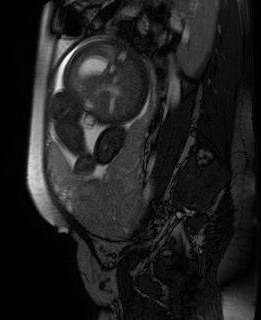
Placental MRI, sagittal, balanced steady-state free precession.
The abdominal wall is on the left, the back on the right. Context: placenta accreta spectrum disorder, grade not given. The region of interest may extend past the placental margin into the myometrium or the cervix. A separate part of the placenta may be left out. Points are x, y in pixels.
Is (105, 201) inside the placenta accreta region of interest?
Yes, it lies within the region.
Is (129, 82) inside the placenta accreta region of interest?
No, it is outside.
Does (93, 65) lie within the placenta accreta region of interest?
No.